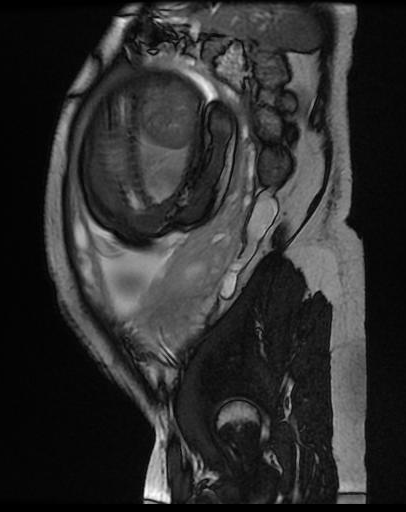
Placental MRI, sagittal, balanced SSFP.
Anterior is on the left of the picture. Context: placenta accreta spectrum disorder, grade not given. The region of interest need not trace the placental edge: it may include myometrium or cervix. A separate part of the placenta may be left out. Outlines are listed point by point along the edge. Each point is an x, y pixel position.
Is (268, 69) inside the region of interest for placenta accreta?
No.
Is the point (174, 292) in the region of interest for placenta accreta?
Yes.
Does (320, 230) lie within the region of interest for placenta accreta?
No, it is outside.
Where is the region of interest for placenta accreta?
Region of interest for placenta accreta: outline 245,147 251,149 253,181 237,251 190,337 174,348 148,344 126,317 140,305 166,255 216,211.